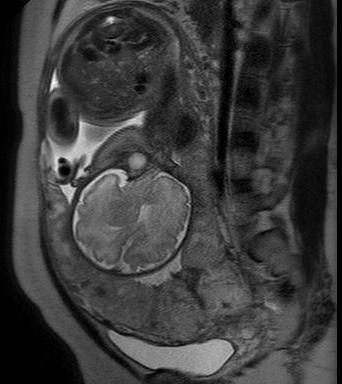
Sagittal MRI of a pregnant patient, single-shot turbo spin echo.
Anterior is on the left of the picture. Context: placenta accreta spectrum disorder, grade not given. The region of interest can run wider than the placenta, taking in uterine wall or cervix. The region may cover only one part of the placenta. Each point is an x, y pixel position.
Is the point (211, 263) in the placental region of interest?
Yes, it lies within the region.
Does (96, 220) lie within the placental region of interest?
No, it lies outside the region.